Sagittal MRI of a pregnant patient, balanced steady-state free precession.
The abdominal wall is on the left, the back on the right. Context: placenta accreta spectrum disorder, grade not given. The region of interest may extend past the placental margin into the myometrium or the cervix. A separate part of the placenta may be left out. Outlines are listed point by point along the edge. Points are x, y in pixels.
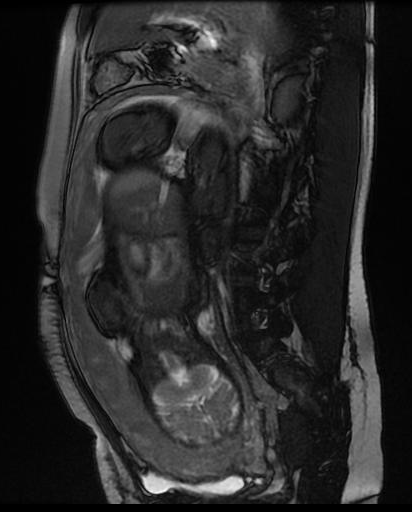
{"placental region of interest": "outline 88,123 88,160 101,211 95,227 86,237 77,267 91,324 118,362 134,396 167,440 200,453 214,450 243,433 240,462 222,480 178,483 161,475 152,475 152,469 131,447 91,389 74,356 64,315 60,243 69,164 76,141"}
From top to bottom the region covers roughly 70% of the picture.